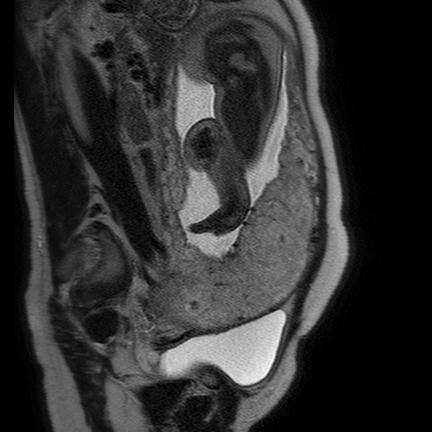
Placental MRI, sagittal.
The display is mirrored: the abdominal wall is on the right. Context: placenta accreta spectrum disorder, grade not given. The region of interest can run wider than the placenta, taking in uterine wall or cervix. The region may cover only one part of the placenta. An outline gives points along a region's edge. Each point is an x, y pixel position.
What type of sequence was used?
Single-shot fast spin echo.
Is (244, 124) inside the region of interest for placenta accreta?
No, it is outside.
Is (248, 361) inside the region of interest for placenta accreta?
No, it lies outside the region.
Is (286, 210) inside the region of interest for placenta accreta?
Yes, it is inside.
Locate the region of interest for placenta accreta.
Region of interest for placenta accreta: outline 291,133 280,177 267,188 239,247 223,263 201,256 176,231 165,232 166,272 151,304 164,321 218,330 288,297 316,254 319,212 314,169.